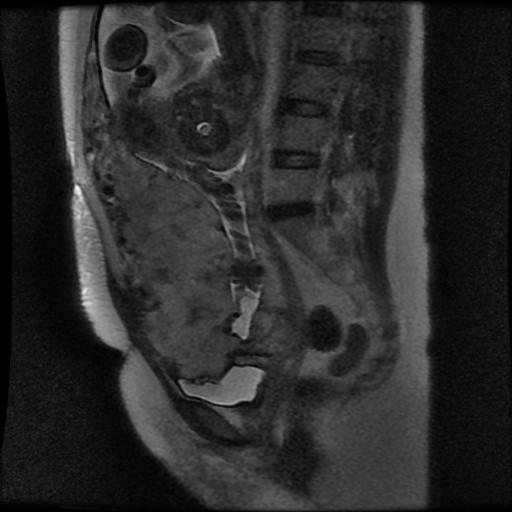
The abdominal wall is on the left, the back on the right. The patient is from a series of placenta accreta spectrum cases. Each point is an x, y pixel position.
Placental MRI, sagittal, single-shot turbo spin echo (ssh-TSE).
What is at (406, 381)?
Subcutaneous fat.
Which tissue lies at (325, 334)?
Rectum or sigmoid colon.
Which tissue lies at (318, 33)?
Maternal vertebral body.
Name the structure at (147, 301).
Placenta.
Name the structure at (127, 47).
Fetal limb.